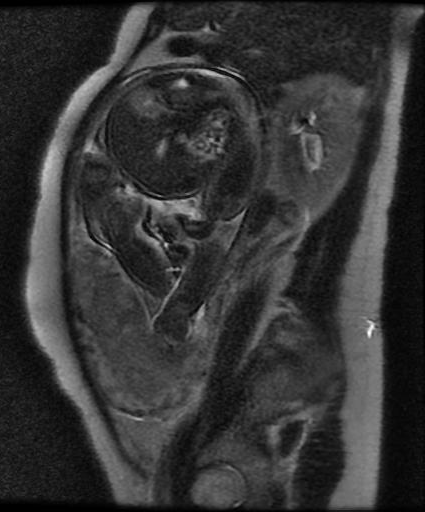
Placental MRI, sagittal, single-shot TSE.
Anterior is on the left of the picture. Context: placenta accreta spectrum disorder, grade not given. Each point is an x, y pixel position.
Fetal trunk: (187, 119).
Fetal limb: (113, 218).
Placenta: (84, 279) and (195, 388).
Paraspinal muscle: (314, 286).
Iliopsoas muscle: (239, 324).
Gluteal muscle: (321, 463).
Femoral head: (217, 483).